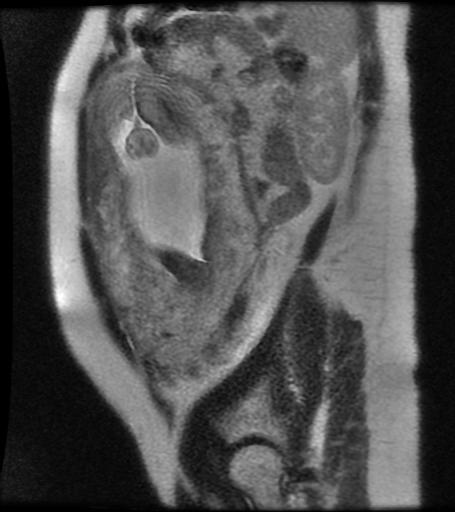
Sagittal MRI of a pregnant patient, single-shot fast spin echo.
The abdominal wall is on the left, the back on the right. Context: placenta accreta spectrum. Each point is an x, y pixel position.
Maternal bowel: (279, 151).
Amniotic fluid: (173, 227).
Subcutaneous fat: (358, 253), (100, 358) and (392, 446).
Placenta: (190, 322).
Hip bone: (283, 404).
Hip or thigh muscle: (205, 454).